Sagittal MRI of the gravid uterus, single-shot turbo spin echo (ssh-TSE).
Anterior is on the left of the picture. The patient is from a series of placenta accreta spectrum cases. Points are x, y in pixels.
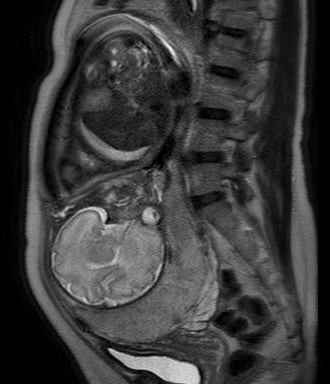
Position of the maternal vertebral body: (200, 182).
Position of the placenta: (179, 221).
Position of the fetal brain: (123, 257) and (86, 270).